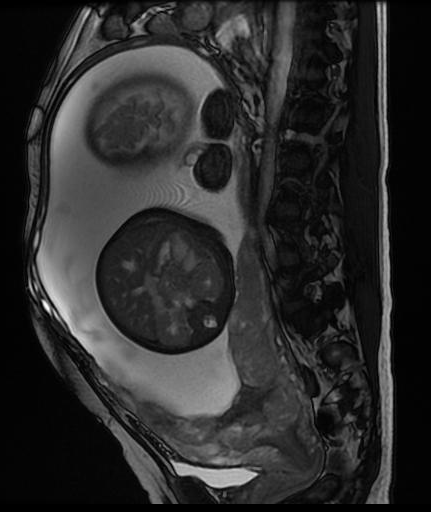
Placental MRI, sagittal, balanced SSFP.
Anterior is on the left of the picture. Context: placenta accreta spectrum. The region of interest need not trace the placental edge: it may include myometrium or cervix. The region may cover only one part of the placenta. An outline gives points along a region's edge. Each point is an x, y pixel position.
{"region of interest for placenta accreta": "outline (255, 222) (275, 317) (310, 397) (312, 423) (324, 449) (322, 468) (307, 477) (272, 472) (259, 464) (215, 469) (181, 461) (100, 379) (99, 366) (124, 389) (171, 417) (214, 420) (228, 413) (241, 384) (229, 338) (229, 311) (239, 289) (239, 250)"}
The region takes up about 8% of the picture's area.